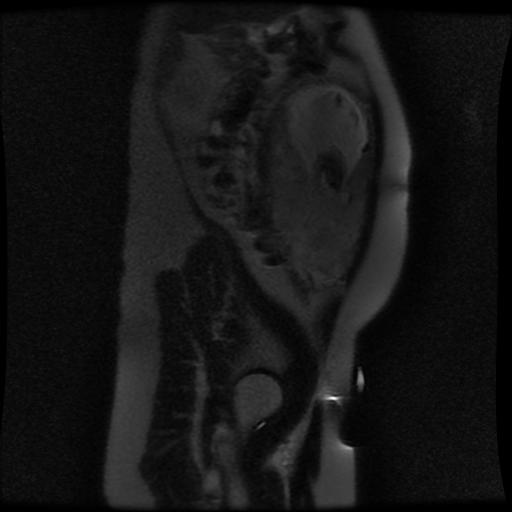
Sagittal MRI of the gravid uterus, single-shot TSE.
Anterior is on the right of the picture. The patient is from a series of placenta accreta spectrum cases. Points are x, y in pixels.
Position of the maternal liver: (171, 52).
Position of the placenta: (294, 196).
Position of the gluteal muscle: (177, 349).
Position of the femoral head: (257, 394).
Position of the hip or thigh muscle: (252, 454).
Position of the subcutaneous fat: (333, 458).